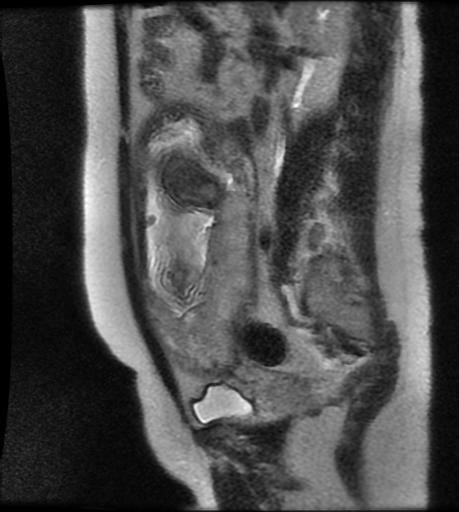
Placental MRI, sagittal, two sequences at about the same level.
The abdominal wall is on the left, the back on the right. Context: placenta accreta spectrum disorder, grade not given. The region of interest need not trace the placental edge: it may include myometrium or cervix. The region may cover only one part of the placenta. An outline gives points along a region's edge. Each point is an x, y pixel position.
Image 1, single-shot turbo spin echo: placental region of interest, outline 232,192 253,195 256,283 237,328 236,368 218,375 182,364 166,350 148,321 143,288 145,281 182,325 191,326 210,286 211,234 225,196.
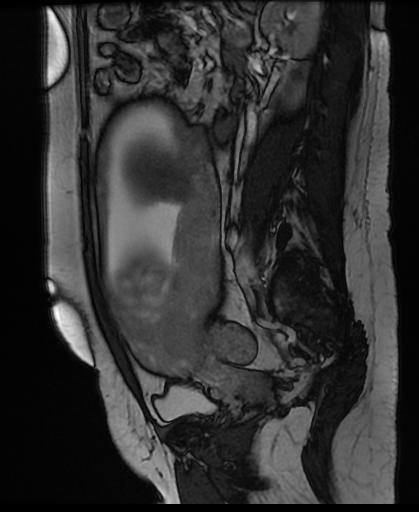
Image 2, balanced steady-state free precession: region of interest, outline 205,186 216,187 219,196 223,294 208,316 211,352 190,376 175,378 137,360 110,314 107,288 129,313 146,322 163,318 178,217 191,194.